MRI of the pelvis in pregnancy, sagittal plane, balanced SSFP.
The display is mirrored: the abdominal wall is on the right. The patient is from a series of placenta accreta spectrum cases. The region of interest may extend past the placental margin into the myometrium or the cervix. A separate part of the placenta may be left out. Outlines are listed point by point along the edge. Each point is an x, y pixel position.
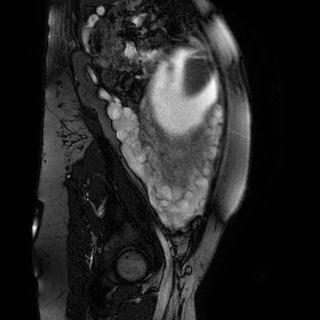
- The region of interest for placenta accreta fills about 6% of the picture.
Region of interest for placenta accreta: outline 144,96 140,97 134,120 144,177 165,219 185,216 202,204 221,130 219,104 211,108 201,125 169,137 148,113.